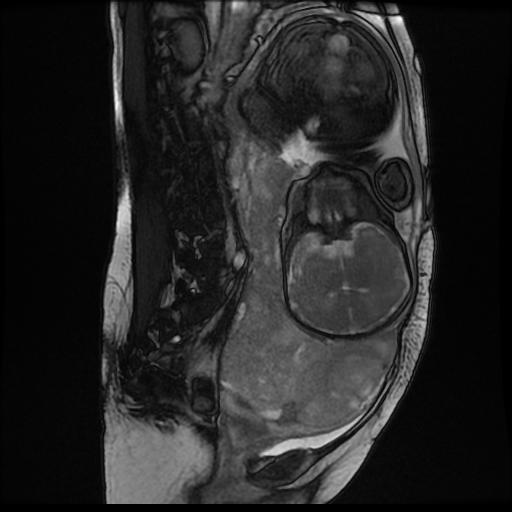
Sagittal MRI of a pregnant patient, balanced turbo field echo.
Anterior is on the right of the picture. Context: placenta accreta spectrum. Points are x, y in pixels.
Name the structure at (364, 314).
Fetal brain.
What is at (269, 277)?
Placenta.
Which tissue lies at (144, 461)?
Subcutaneous fat.
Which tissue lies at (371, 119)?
Fetal trunk.